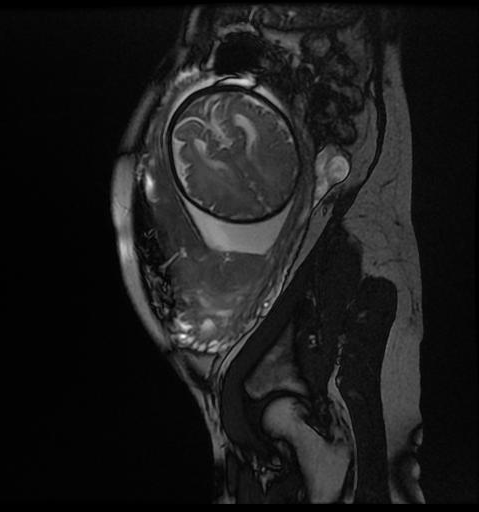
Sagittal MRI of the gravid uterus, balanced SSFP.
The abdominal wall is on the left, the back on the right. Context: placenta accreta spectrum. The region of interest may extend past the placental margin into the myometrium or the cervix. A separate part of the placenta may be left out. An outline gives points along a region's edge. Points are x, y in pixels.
The region of interest for placenta accreta spans about 50% of the picture's height. It takes up about 5% of the picture's area.
Position of the region of interest for placenta accreta: outline 171,96 161,129 166,175 190,220 212,248 265,255 266,299 247,334 228,348 182,341 178,277 142,180 144,145.